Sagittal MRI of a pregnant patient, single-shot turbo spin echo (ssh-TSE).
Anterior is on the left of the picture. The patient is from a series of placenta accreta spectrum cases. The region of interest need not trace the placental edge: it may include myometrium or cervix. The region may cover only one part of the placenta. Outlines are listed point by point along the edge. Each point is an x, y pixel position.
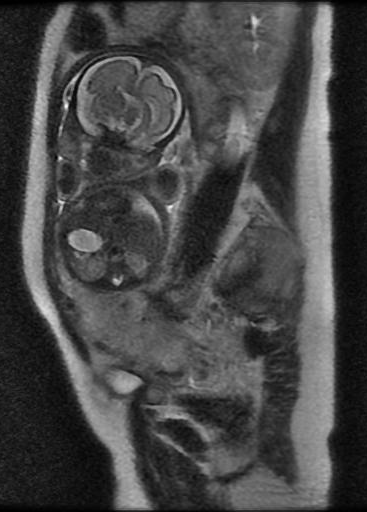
{"placenta accreta region of interest": "outline 182,195 181,246 162,324 152,350 142,361 122,360 96,343 72,317 60,294 54,246 65,269 85,288 120,293 141,287 155,278 165,257"}
The region spans about 30% of the picture's height. It takes up about 4% of the picture's area.